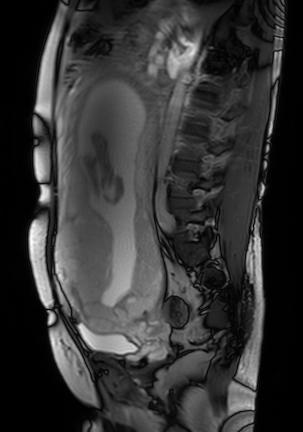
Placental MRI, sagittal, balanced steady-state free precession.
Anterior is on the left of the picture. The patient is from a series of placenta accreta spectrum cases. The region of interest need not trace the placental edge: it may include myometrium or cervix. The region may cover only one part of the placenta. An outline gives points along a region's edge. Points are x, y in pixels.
Position of the placenta accreta region of interest: outline 71,158 84,181 86,203 103,219 112,241 111,279 99,293 110,309 134,288 139,161 164,269 160,310 168,327 165,338 139,348 127,334 90,328 67,301 55,277 54,241 59,179.
The region spans about 45% of the picture's height.